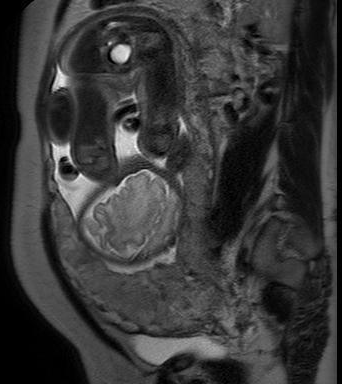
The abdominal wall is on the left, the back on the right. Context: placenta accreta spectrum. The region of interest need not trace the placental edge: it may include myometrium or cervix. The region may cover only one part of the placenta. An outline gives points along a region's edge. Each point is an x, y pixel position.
Placental MRI, sagittal.
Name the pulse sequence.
Single-shot turbo spin echo (ssh-TSE).
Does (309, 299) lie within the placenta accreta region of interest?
No, it is outside.
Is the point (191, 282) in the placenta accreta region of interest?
Yes.
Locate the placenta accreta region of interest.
Placenta accreta region of interest: outline (205, 135) (214, 151) (207, 243) (230, 291) (234, 331) (225, 339) (122, 331) (79, 297) (64, 271) (50, 207) (59, 194) (81, 243) (108, 271) (135, 277) (153, 265) (169, 265) (178, 254) (188, 208) (184, 172).